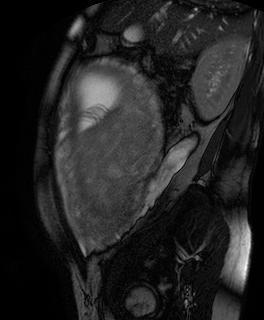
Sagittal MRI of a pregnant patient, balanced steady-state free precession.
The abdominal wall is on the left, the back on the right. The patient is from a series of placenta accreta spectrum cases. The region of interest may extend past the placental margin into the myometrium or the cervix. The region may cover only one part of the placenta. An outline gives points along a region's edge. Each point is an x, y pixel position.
From top to bottom the placenta accreta region of interest covers roughly 60% of the picture. At its thickest the region measures about 45% of its long extent.
Placenta accreta region of interest: outline 118,58 138,67 150,81 161,111 163,149 132,224 108,247 92,249 85,255 66,218 58,188 54,153 59,114 64,95 75,80 76,133 97,127 116,108 119,85 101,69 87,70 94,61.